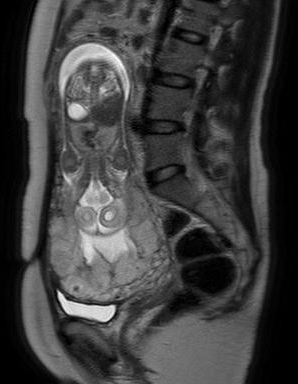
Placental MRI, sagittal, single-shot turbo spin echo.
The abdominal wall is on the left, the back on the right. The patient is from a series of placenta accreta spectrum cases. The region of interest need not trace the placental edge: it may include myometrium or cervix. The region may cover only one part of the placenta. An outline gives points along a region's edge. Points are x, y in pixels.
- From top to bottom the region of interest for placenta accreta covers roughly 35% of the picture.
- It fills about 8% of the picture.
Position of the region of interest for placenta accreta: outline 58,176 68,186 80,253 88,263 93,247 110,262 121,253 135,253 129,236 128,179 138,180 171,260 170,286 157,304 127,308 115,302 89,303 59,287 48,262 48,213.